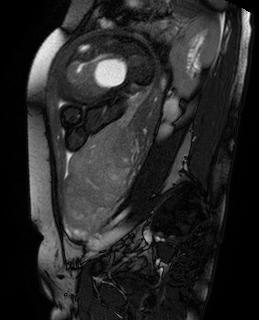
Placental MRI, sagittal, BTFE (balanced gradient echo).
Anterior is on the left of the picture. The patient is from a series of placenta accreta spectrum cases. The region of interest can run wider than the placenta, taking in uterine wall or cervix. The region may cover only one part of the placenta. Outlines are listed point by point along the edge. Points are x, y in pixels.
The placental region of interest spans about 50% of the picture's height. At its thickest the region measures about 40% of its long extent.
Placental region of interest: outline (147, 88) (162, 97) (156, 131) (123, 202) (96, 236) (83, 244) (67, 235) (57, 192) (70, 177) (71, 159) (78, 150) (89, 138) (122, 118) (133, 98).